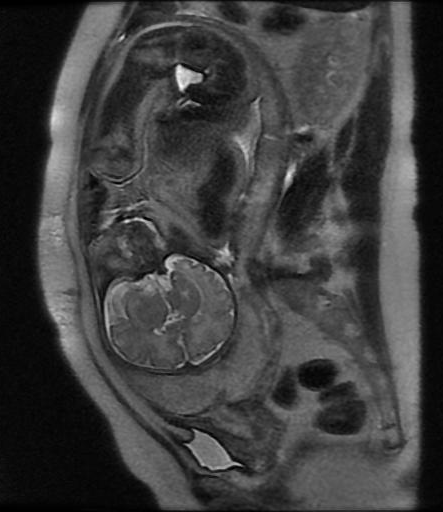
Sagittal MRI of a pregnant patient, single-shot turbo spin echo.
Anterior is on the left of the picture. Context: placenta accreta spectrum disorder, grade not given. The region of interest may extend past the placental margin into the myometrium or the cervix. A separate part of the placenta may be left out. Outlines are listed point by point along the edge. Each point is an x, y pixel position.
{"placental region of interest": "outline 265,69 273,76 283,106 288,153 277,196 250,258 256,291 281,330 277,360 262,402 280,430 275,447 257,470 231,457 204,432 155,409 118,371 196,376 231,350 241,325 236,246 255,184"}
The region takes up about 8% of the picture's area. From top to bottom the region covers roughly 80% of the picture.